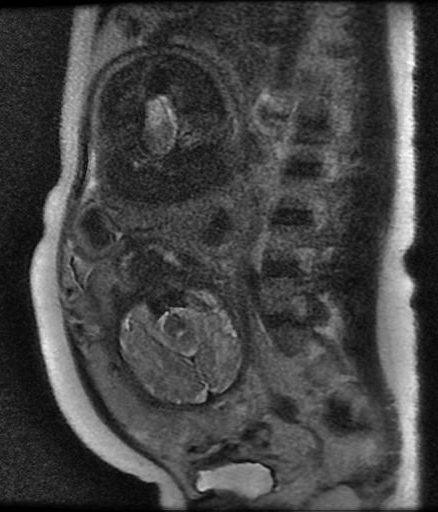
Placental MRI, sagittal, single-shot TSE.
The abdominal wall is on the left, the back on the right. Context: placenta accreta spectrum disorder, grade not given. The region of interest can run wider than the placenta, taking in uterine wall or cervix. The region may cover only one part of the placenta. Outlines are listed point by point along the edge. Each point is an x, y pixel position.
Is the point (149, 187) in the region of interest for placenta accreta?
No, it is outside.
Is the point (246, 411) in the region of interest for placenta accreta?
Yes, it is inside.
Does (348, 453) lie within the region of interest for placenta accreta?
No.
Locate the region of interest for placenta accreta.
Region of interest for placenta accreta: outline 61,247 106,358 143,407 170,413 219,406 256,370 266,417 248,450 218,468 204,470 163,460 121,430 85,376 71,345 62,310.